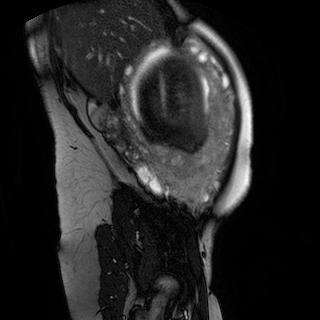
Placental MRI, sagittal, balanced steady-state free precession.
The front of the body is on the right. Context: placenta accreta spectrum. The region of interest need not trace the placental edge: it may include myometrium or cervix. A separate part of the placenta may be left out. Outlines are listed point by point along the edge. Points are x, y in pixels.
Position of the placenta accreta region of interest: outline 212,75 208,75 211,130 201,153 189,158 147,145 130,116 133,141 160,185 168,196 195,211 206,208 220,186 236,121 234,101.
- The region spans about 40% of the picture's height.